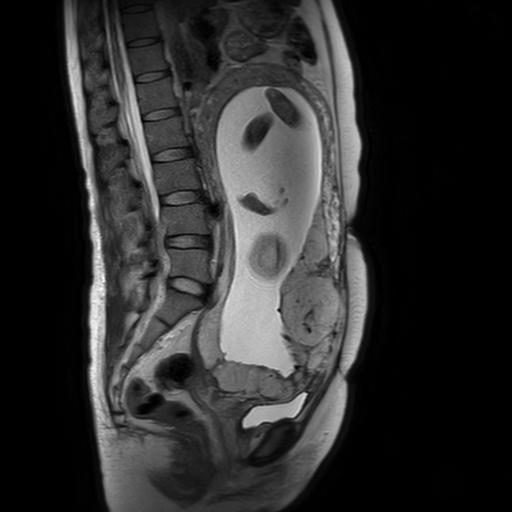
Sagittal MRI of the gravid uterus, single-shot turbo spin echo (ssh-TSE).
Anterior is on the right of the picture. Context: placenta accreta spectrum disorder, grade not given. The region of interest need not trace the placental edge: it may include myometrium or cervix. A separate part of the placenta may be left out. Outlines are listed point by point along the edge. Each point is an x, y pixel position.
- From top to bottom the placental region of interest covers roughly 45% of the picture.
- It takes up about 5% of the picture's area.
Position of the placental region of interest: outline (328, 195) (320, 201) (300, 259) (284, 283) (278, 310) (297, 369) (287, 379) (266, 368) (241, 367) (224, 360) (218, 350) (217, 322) (226, 292) (228, 261) (215, 299) (200, 314) (194, 334) (199, 375) (193, 384) (202, 407) (224, 414) (291, 396) (319, 373) (338, 335) (342, 305) (336, 203).